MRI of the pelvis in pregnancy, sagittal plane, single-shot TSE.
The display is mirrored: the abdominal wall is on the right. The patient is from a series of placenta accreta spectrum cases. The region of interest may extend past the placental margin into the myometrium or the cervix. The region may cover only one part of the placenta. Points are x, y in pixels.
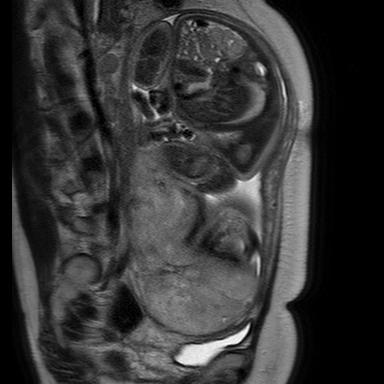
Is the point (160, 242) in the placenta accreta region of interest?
Yes, it is inside.
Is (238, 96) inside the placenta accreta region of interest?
No, it lies outside the region.
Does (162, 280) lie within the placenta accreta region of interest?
Yes, it lies within the region.